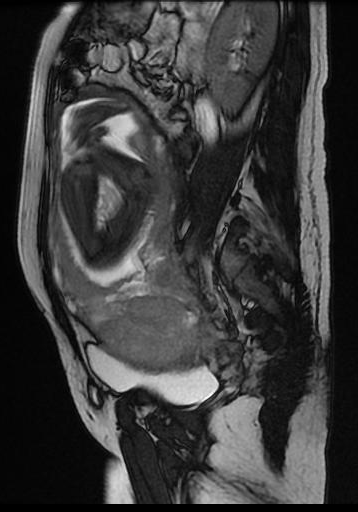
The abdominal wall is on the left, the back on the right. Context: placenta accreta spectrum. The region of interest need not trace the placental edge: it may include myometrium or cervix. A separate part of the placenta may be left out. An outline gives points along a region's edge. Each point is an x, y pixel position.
MRI of the pelvis in pregnancy, sagittal plane, balanced SSFP.
- The region of interest for placenta accreta fills about 9% of the picture.
Region of interest for placenta accreta: outline 143,127 162,137 175,191 174,241 195,302 213,326 210,365 186,373 149,375 105,352 71,312 52,266 56,202 68,250 84,274 103,289 136,274 156,202 152,167 131,146.